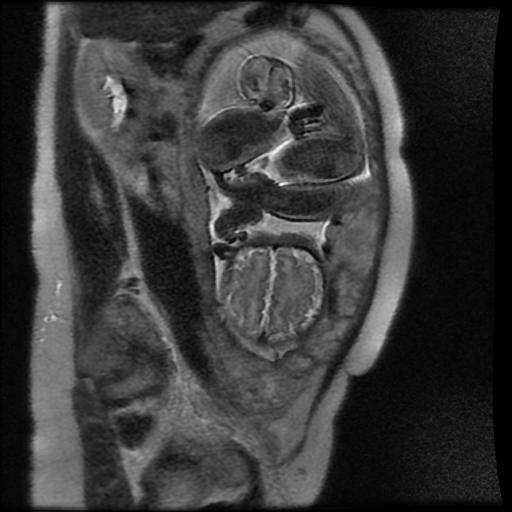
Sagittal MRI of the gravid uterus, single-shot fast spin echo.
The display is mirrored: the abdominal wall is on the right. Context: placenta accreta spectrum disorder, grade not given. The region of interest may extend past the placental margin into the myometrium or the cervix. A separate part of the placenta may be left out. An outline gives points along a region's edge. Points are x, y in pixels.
Position of the placental region of interest: outline (184, 127) (179, 160) (194, 240) (203, 316) (217, 375) (228, 400) (235, 407) (250, 414) (271, 413) (326, 361) (370, 285) (377, 220) (373, 183) (357, 185) (328, 231) (331, 297) (326, 318) (297, 351) (271, 365) (254, 357) (236, 342) (224, 328) (215, 308) (211, 257) (205, 233) (203, 185) (194, 168) (192, 148).
- From top to bottom the region covers roughly 55% of the picture.
- It takes up about 6% of the picture's area.